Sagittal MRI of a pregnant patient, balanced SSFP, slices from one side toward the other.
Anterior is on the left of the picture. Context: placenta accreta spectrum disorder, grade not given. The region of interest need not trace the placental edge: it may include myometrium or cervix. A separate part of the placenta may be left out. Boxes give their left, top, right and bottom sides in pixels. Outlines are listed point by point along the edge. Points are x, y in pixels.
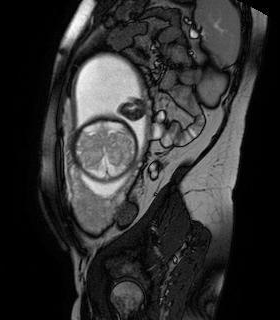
Image 1: region of interest for placenta accreta, outline (73, 165) (82, 183) (99, 197) (111, 197) (136, 174) (111, 223) (96, 237) (88, 234) (75, 221) (72, 213) (70, 169).
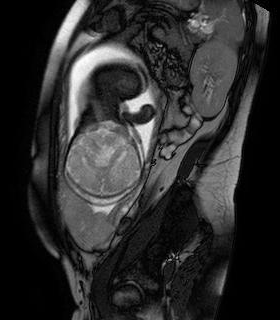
Image 2: region of interest, outline (61, 169) (65, 182) (93, 213) (102, 213) (108, 216) (116, 207) (134, 199) (120, 221) (114, 238) (107, 249) (94, 249) (92, 251) (83, 249) (70, 238) (61, 221) (56, 192).
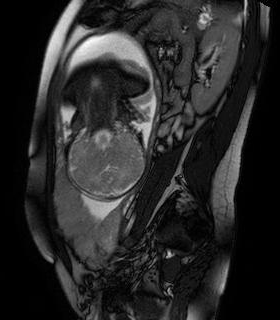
Image 3: region of interest, outline (63, 161) (70, 185) (93, 219) (98, 222) (106, 218) (121, 204) (116, 239) (109, 256) (98, 266) (86, 264) (74, 251) (54, 214) (56, 174).
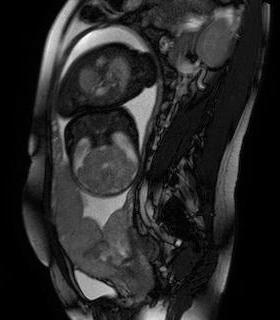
Image 4: region of interest, outline (61, 159) (67, 166) (69, 181) (80, 192) (78, 214) (96, 221) (101, 240) (111, 216) (133, 211) (136, 240) (154, 269) (151, 290) (135, 294) (121, 280) (91, 275) (62, 251) (50, 199) (54, 161).
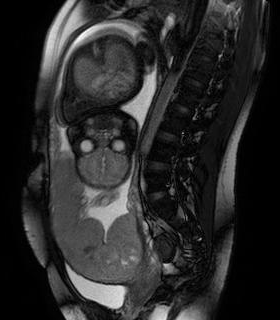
Image 5: region of interest, outline (64, 153) (72, 159) (76, 182) (82, 188) (75, 201) (79, 217) (99, 220) (102, 243) (107, 244) (117, 218) (139, 210) (160, 269) (158, 280) (147, 288) (92, 280) (77, 272) (64, 256) (50, 211) (52, 156).
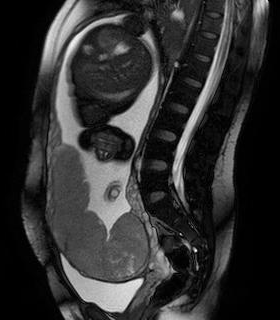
Image 6: region of interest, outline (59, 144) (68, 145) (79, 155) (87, 178) (87, 202) (80, 209) (95, 215) (104, 228) (105, 240) (110, 239) (117, 220) (133, 209) (127, 186) (130, 179) (136, 179) (156, 233) (158, 255) (153, 265) (127, 279) (110, 280) (86, 275) (67, 260) (46, 216) (45, 162).
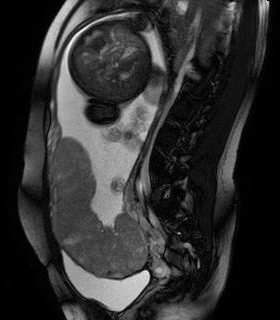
Image 7: region of interest, outline (60, 136) (85, 147) (95, 188) (90, 210) (104, 227) (116, 231) (118, 217) (133, 211) (160, 233) (162, 252) (151, 268) (125, 277) (101, 276) (64, 251) (49, 220) (47, 148).
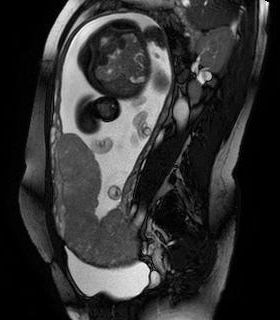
Image 8: region of interest, box left=52, top=134, right=139, bottom=265.
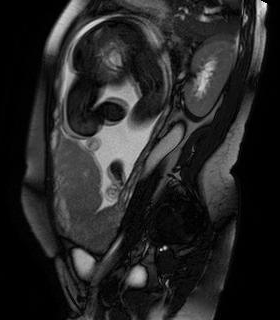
Image 9: region of interest, box left=51, top=137, right=122, bottom=255.
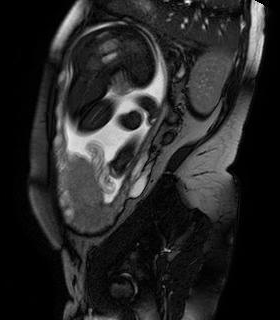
Image 10: region of interest, outline (75, 156) (85, 158) (89, 163) (92, 177) (99, 189) (99, 200) (103, 204) (113, 202) (127, 177) (127, 193) (122, 210) (103, 233) (87, 235) (68, 228) (61, 212) (55, 195) (55, 179) (62, 167).